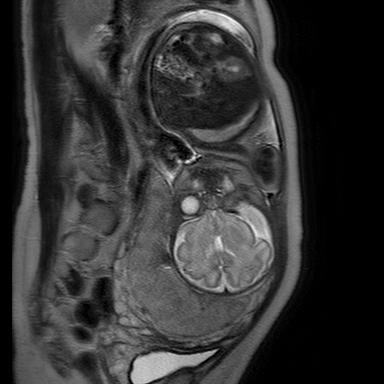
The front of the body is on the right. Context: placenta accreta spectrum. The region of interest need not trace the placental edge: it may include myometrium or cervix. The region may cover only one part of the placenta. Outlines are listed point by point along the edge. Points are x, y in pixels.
Sagittal MRI of a pregnant patient.
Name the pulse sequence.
Single-shot TSE.
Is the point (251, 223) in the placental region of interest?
No, it lies outside the region.
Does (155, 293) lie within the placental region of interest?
Yes, it is inside.
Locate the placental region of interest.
Placental region of interest: outline 148,168 111,262 120,319 106,326 100,351 112,359 223,339 249,320 268,282 247,296 225,297 198,293 180,281 166,248 169,190 166,181.